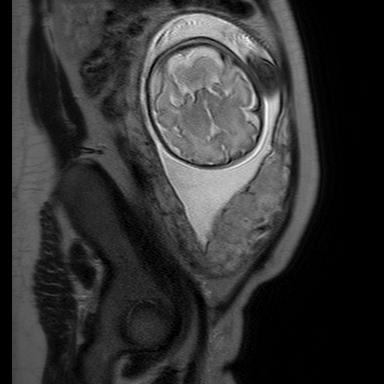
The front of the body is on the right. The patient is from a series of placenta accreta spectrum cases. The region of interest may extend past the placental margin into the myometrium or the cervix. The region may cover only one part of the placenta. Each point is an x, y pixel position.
MRI of the pelvis in pregnancy, sagittal plane, single-shot turbo spin echo (ssh-TSE).
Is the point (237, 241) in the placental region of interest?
Yes.
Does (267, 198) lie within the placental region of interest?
Yes.
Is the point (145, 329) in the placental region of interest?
No, it lies outside the region.